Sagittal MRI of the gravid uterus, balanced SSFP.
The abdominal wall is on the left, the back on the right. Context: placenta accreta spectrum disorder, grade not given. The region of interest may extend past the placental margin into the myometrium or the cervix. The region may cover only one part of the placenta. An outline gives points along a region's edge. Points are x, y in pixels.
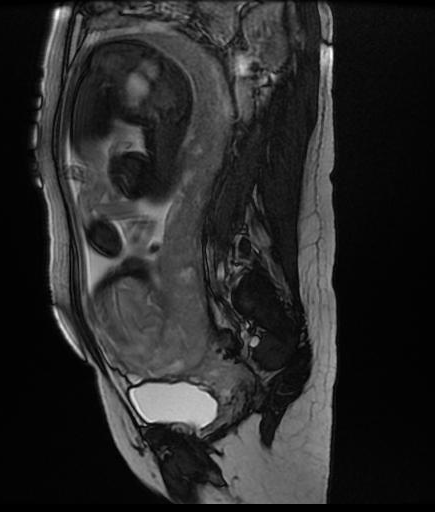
At its thickest the placenta accreta region of interest measures about 15% of its long extent. It spans about 65% of the picture's height.
Position of the placenta accreta region of interest: outline 169,35 189,39 210,52 226,73 235,114 225,158 213,184 203,240 212,325 207,348 188,372 149,378 137,374 168,335 169,307 160,258 168,242 169,224 184,205 200,98 194,73 141,37.